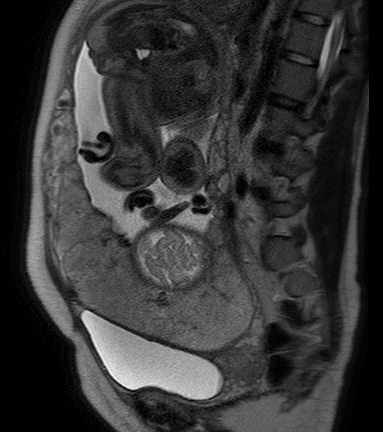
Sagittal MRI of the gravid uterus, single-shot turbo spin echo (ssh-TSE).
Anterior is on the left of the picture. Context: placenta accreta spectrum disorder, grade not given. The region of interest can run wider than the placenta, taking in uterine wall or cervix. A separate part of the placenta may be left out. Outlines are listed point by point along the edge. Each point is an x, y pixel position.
From top to bottom the placenta accreta region of interest covers roughly 45% of the picture.
{"placenta accreta region of interest": "outline 71,160 90,212 107,221 105,234 124,249 134,278 157,293 180,294 202,286 212,265 208,229 221,206 230,245 256,297 239,341 219,351 195,352 78,304 60,280 50,249 50,201"}